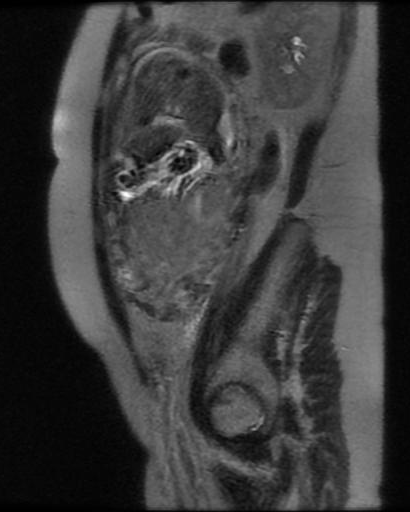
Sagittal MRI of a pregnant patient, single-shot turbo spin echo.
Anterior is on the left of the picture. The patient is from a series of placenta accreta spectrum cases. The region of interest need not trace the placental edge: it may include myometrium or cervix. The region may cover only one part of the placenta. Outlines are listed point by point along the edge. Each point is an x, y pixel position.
{"placenta accreta region of interest": "outline (239, 140) (244, 183) (208, 288) (196, 308) (181, 315) (141, 310) (123, 295) (108, 258) (105, 185) (124, 204) (145, 192) (176, 196) (225, 168)"}
The region is at most about 55% as thick as it is long. It fills about 7% of the picture.